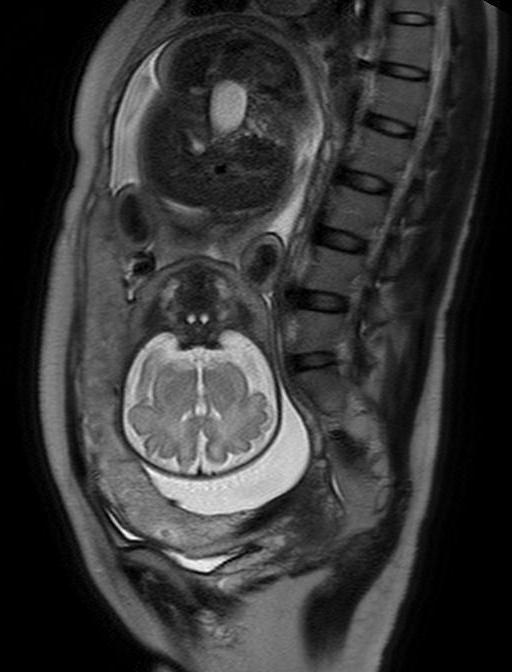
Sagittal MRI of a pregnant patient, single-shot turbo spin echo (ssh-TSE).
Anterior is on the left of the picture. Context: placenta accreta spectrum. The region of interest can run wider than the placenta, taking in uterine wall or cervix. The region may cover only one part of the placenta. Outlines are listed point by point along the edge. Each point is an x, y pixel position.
Region of interest for placenta accreta: outline (99, 186) (105, 194) (122, 313) (111, 415) (117, 437) (165, 502) (200, 515) (241, 513) (281, 501) (294, 493) (319, 460) (326, 486) (342, 511) (339, 526) (319, 549) (252, 545) (193, 559) (143, 540) (126, 530) (109, 511) (97, 486) (77, 379) (84, 327) (77, 260) (79, 223) (87, 198).
Measurements: The region spans about 55% of the picture's height.